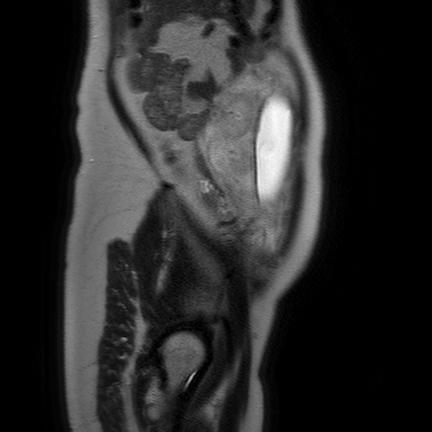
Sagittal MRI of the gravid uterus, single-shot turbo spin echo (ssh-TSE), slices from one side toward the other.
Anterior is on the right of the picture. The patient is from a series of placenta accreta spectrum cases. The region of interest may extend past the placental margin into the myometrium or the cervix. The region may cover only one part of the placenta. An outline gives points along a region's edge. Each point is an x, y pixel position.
Image 1: placenta accreta region of interest, outline (253, 70) (231, 79) (218, 91) (197, 146) (205, 172) (225, 205) (243, 218) (255, 218) (258, 213) (254, 133) (261, 103) (273, 88) (267, 74).
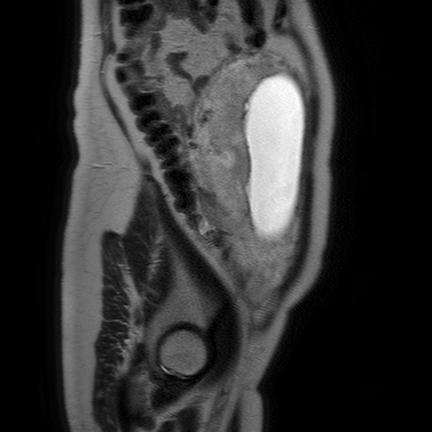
Image 2: region of interest, outline (267, 51) (240, 53) (219, 63) (194, 106) (188, 150) (197, 199) (251, 303) (269, 292) (285, 271) (295, 231) (295, 214) (279, 237) (260, 243) (242, 189) (247, 179) (242, 110) (258, 80) (285, 68) (284, 57).
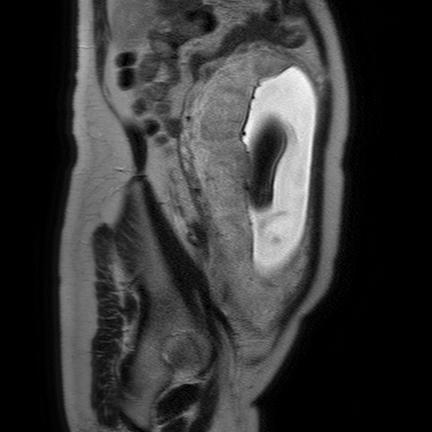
Image 3: region of interest, outline (274, 47) (248, 48) (201, 69) (185, 103) (179, 145) (202, 213) (213, 298) (244, 336) (257, 336) (273, 322) (302, 274) (300, 244) (283, 271) (256, 274) (242, 207) (247, 166) (239, 137) (254, 84) (292, 58).
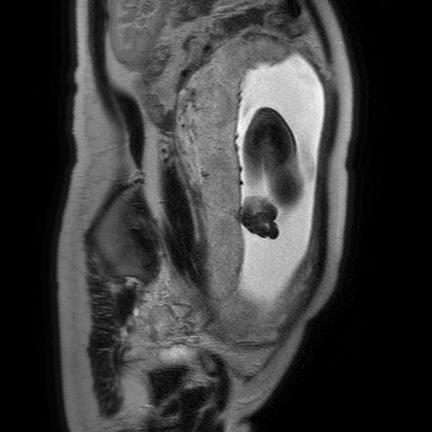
Image 4: region of interest, outline (253, 28) (206, 55) (176, 101) (177, 152) (205, 246) (212, 315) (236, 284) (242, 252) (233, 135) (243, 70) (258, 60) (272, 63) (288, 54) (286, 43) (273, 33).
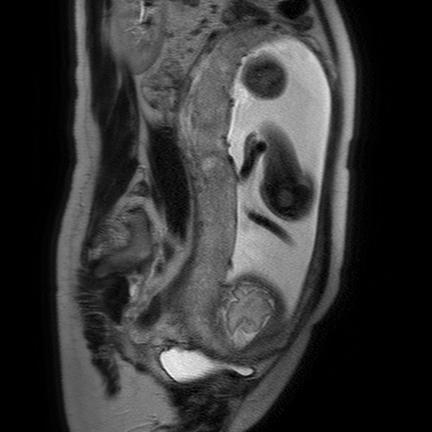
Image 5: region of interest, outline (261, 22) (236, 26) (208, 38) (190, 71) (179, 110) (178, 139) (194, 201) (191, 249) (178, 308) (184, 332) (207, 354) (227, 354) (211, 314) (228, 261) (234, 222) (233, 173) (223, 138) (232, 71) (246, 50) (291, 28).
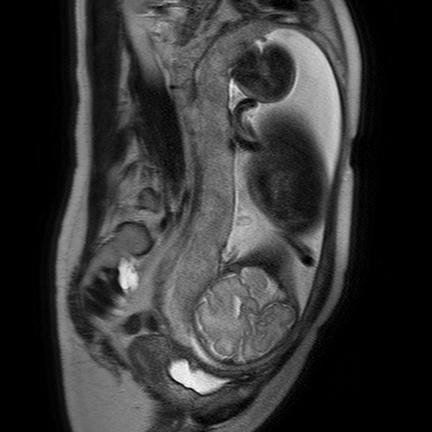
Image 6: region of interest, outline (262, 20) (227, 24) (196, 70) (191, 126) (195, 184) (187, 219) (157, 269) (155, 313) (164, 325) (158, 334) (139, 336) (131, 347) (134, 365) (147, 379) (161, 379) (171, 358) (195, 359) (187, 337) (189, 305) (217, 271) (229, 227) (227, 68) (249, 43) (274, 28).
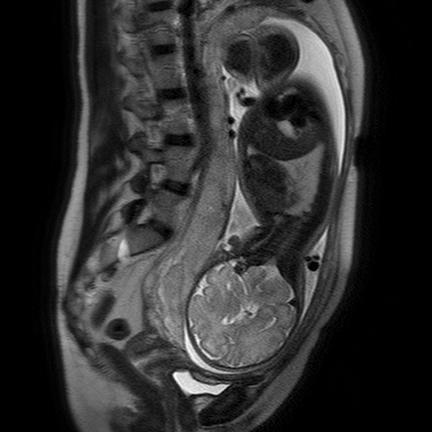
Image 7: region of interest, outline (259, 5) (239, 5) (206, 28) (202, 62) (210, 152) (178, 237) (143, 280) (148, 318) (126, 350) (131, 362) (145, 370) (183, 362) (180, 320) (186, 294) (225, 226) (232, 195) (232, 145) (219, 48) (225, 36) (255, 24) (271, 9).
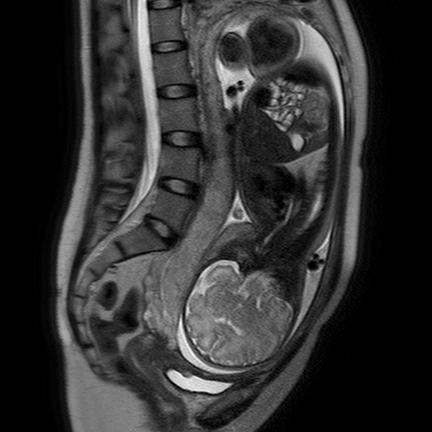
Image 8: region of interest, outline (228, 11) (210, 26) (201, 39) (200, 85) (211, 151) (204, 187) (190, 226) (180, 242) (148, 264) (144, 319) (149, 331) (137, 337) (127, 351) (134, 365) (144, 372) (153, 372) (172, 361) (186, 368) (175, 339) (183, 297) (194, 270) (228, 209) (231, 193) (229, 153) (220, 95) (211, 60) (216, 38).
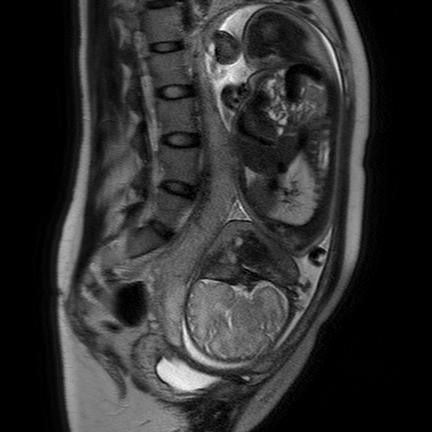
Image 9: region of interest, outline (203, 74) (198, 82) (208, 167) (199, 205) (180, 236) (148, 274) (150, 331) (179, 347) (182, 347) (179, 311) (188, 277) (222, 222) (233, 188) (227, 134).
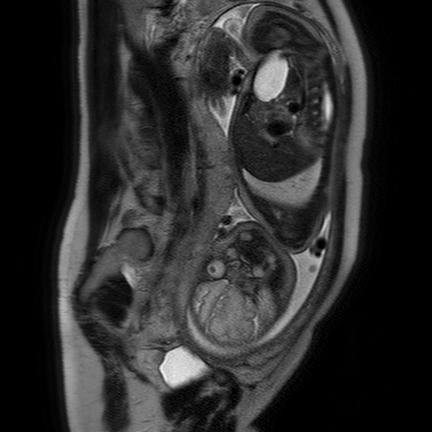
Image 10: region of interest, outline (188, 96) (197, 173) (193, 213) (176, 284) (175, 321) (179, 329) (198, 265) (229, 200) (231, 189) (224, 139) (218, 122) (202, 105).
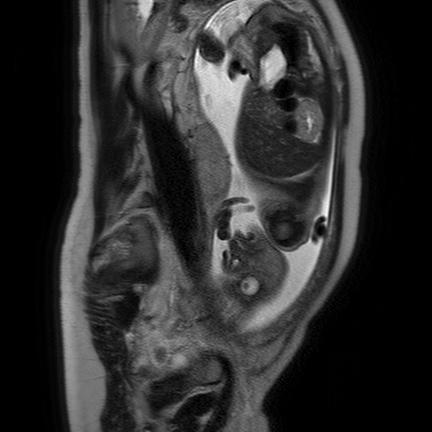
Image 11: region of interest, outline (181, 105) (176, 105) (179, 125) (206, 212) (227, 188) (227, 154) (213, 125).